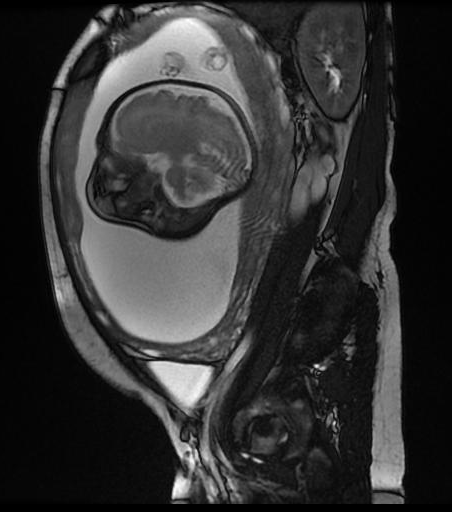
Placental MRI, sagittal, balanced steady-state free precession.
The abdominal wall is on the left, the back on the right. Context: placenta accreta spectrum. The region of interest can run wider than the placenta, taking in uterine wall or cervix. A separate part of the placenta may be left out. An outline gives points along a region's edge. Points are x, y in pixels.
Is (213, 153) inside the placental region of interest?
No.
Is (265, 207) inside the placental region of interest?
Yes.
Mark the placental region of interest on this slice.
Placental region of interest: outline 204,8 224,8 246,20 279,54 283,89 292,106 297,168 241,338 225,357 188,362 153,357 137,347 141,342 173,345 202,338 228,313 248,194 259,174 262,155 262,137 238,76 236,53 202,14.